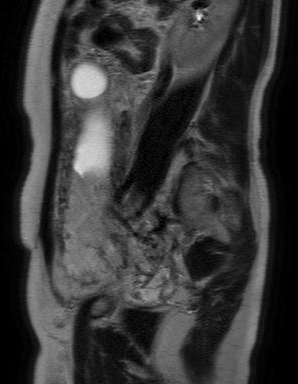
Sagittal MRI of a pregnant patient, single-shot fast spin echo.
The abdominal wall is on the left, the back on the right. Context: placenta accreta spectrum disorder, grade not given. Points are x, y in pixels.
Maternal bowel: (121, 24) and (122, 78).
Iliopsoas muscle: (167, 122) and (146, 176).
Gluteal muscle: (231, 289).
Femoral head: (176, 304).
Hip or thigh muscle: (116, 346).